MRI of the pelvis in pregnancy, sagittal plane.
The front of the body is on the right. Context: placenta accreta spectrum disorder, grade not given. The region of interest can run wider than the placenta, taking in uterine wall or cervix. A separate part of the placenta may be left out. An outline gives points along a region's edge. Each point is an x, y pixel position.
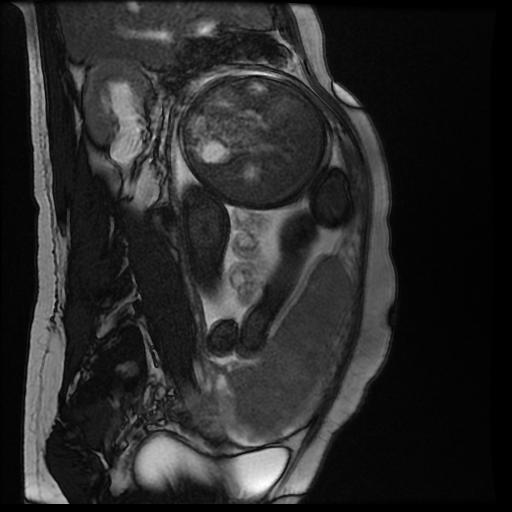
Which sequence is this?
Balanced turbo field echo.
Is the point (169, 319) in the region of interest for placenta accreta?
No.
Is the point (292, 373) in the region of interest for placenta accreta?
Yes, it is inside.
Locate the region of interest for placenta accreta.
Region of interest for placenta accreta: outline 335,252 310,272 259,361 214,363 216,407 233,443 273,443 312,420 335,369 352,302 350,274.